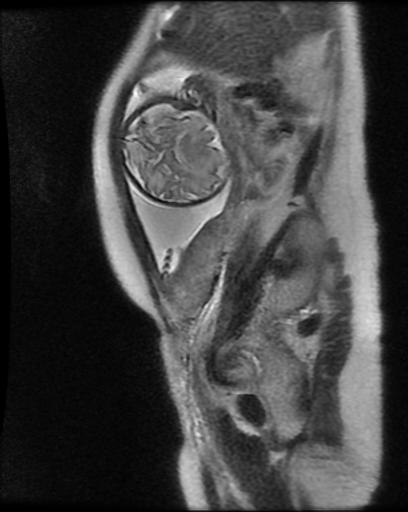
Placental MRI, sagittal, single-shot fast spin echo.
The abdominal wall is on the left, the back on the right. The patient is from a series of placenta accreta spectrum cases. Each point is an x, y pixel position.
Maternal bowel: (257, 62).
Subcutaneous fat: (345, 207).
Amniotic fluid: (170, 229).
Placenta: (210, 230) and (193, 286).
Iliopsoas muscle: (243, 292).
Gluteal muscle: (335, 343) and (316, 402).
Hip or thigh muscle: (247, 456).